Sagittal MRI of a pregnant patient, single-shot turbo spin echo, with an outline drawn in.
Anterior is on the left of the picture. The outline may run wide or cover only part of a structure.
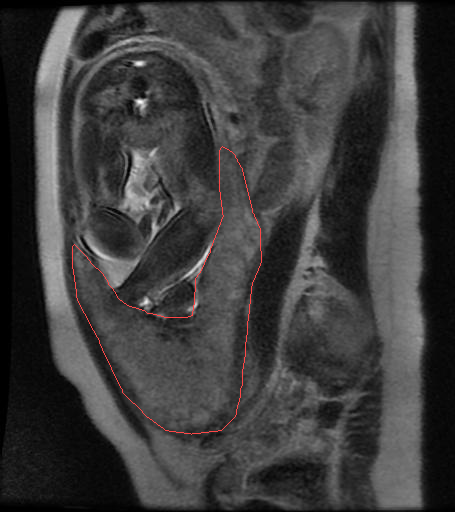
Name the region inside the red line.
The placental region of interest. It fills about 10% of the picture. It spans about 55% of the picture's height.